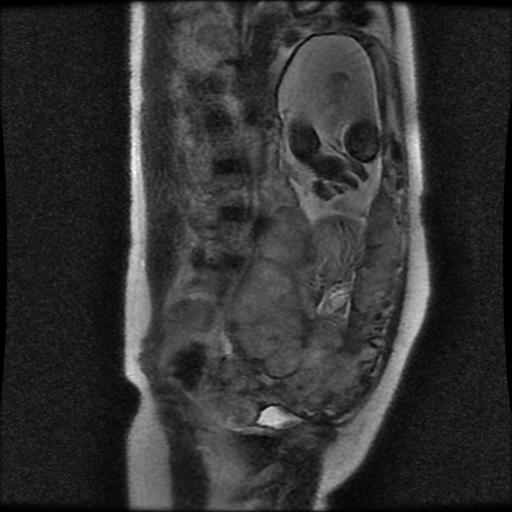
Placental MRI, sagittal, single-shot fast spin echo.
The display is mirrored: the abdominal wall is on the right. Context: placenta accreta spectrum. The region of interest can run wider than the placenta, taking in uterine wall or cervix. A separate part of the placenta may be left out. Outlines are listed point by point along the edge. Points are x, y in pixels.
The region of interest for placenta accreta spans about 60% of the picture's height. It fills about 10% of the picture.
Position of the region of interest for placenta accreta: outline (274, 118) (262, 188) (270, 225) (230, 299) (232, 344) (219, 362) (212, 393) (235, 414) (278, 403) (320, 422) (354, 404) (372, 369) (399, 263) (398, 222) (384, 178) (366, 226) (351, 321) (334, 326) (319, 314) (303, 321) (296, 294) (304, 214) (279, 158).